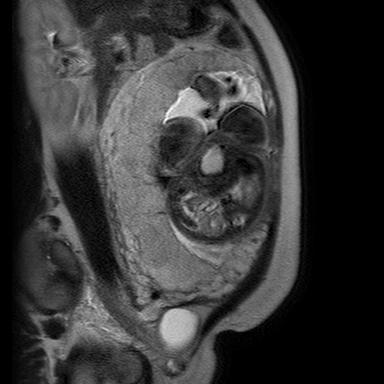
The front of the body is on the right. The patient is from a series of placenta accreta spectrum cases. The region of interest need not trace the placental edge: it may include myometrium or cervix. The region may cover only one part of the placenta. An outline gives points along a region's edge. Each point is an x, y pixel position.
MRI of the pelvis in pregnancy, sagittal plane, single-shot TSE.
The placental region of interest is at most about 25% as thick as it is long.
Position of the placental region of interest: outline (205, 48) (178, 52) (133, 73) (120, 84) (103, 117) (98, 155) (132, 304) (158, 308) (223, 292) (221, 272) (198, 261) (173, 233) (153, 168) (163, 117) (192, 73) (239, 65) (232, 56).